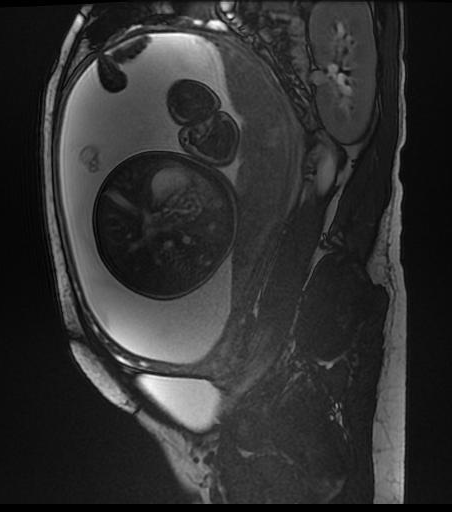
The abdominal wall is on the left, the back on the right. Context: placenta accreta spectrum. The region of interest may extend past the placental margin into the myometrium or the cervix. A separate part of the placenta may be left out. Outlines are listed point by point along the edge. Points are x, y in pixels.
Sagittal MRI of the gravid uterus, balanced steady-state free precession.
The placental region of interest fills about 7% of the picture. It is at most about 20% as thick as it is long.
Position of the placental region of interest: outline (224, 35) (235, 36) (254, 51) (280, 82) (305, 133) (296, 203) (262, 291) (243, 367) (233, 380) (192, 375) (218, 345) (229, 322) (234, 248) (243, 218) (236, 186) (243, 172) (247, 122) (230, 87) (221, 45).